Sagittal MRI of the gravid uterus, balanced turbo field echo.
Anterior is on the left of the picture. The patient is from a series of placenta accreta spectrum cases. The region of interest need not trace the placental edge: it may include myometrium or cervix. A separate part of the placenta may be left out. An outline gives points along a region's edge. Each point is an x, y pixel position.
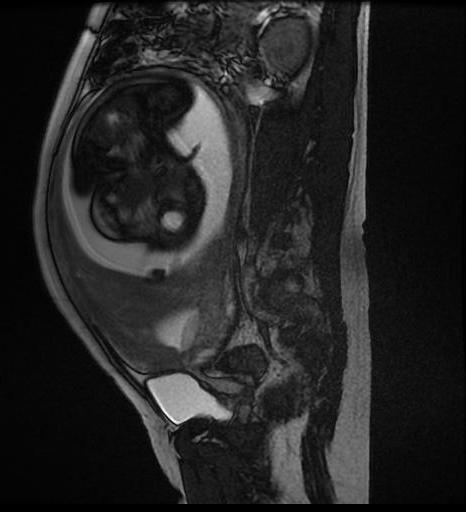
The placenta accreta region of interest takes up about 7% of the picture's area.
{"placenta accreta region of interest": "outline 55,172 68,228 81,252 102,270 168,282 202,260 218,240 227,236 231,240 233,322 223,348 209,365 159,373 140,371 127,363 71,302 47,234 48,183"}